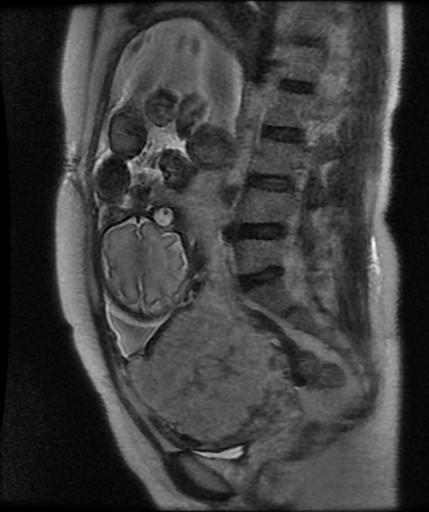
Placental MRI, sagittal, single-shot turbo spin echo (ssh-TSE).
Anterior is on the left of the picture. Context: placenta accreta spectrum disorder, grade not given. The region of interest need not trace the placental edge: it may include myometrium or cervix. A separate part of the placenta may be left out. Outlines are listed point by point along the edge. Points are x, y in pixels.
Position of the placental region of interest: outline 212,169 221,175 217,224 225,263 248,316 267,331 285,363 297,411 283,425 237,444 201,449 166,434 136,396 126,366 128,356 147,355 152,335 197,286 199,251 184,223 183,203 200,173.
At its thickest the region measures about 50% of its long extent. From top to bottom the region covers roughly 55% of the picture.